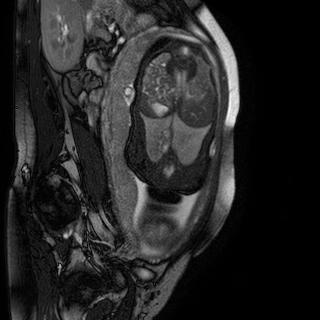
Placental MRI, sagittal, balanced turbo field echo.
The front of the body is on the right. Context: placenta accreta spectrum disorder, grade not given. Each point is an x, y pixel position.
Position of the maternal kidney: (73, 18) and (59, 58).
Position of the fetal trunk: (176, 62) and (182, 140).
Position of the fetal limb: (143, 167).
Position of the placenta: (124, 207).
Position of the amniotic fluid: (183, 211).